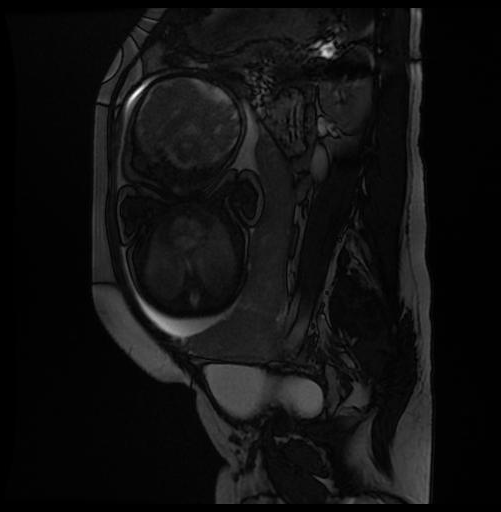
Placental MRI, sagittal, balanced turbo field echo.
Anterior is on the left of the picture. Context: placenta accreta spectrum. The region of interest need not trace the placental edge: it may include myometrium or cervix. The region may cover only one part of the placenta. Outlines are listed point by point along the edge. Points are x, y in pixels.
At its thickest the placental region of interest measures about 25% of its long extent.
Position of the placental region of interest: outline 266,130 291,179 291,234 279,329 284,355 260,365 206,360 182,339 214,325 238,300 248,275 251,244 266,210 267,194 255,148.